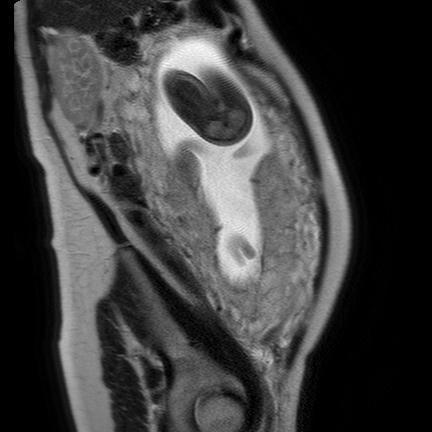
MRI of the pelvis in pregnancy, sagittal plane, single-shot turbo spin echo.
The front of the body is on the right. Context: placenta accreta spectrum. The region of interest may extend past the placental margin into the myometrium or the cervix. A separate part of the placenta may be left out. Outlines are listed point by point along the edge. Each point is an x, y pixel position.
The placental region of interest takes up about 9% of the picture's area. From top to bottom the region covers roughly 45% of the picture.
{"placental region of interest": "outline 277,152 264,160 256,176 264,273 242,289 222,281 214,266 209,213 168,163 153,156 141,177 151,212 203,283 216,313 233,337 250,342 280,342 294,333 315,288 322,220 310,190"}